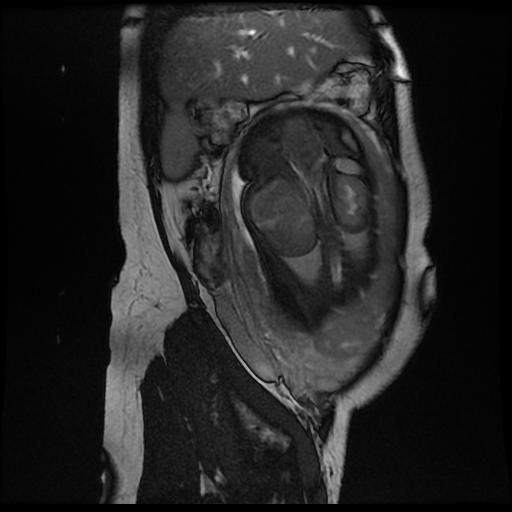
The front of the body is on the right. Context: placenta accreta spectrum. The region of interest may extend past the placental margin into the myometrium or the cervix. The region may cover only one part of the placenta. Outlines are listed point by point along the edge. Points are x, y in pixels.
Placental MRI, sagittal, balanced SSFP.
The placenta accreta region of interest fills about 4% of the picture. It spans about 50% of the picture's height.
Placenta accreta region of interest: outline 371,153 376,171 377,261 368,291 349,311 335,317 323,335 296,334 273,318 246,255 286,374 304,396 319,399 365,370 386,325 397,277 394,194 390,168.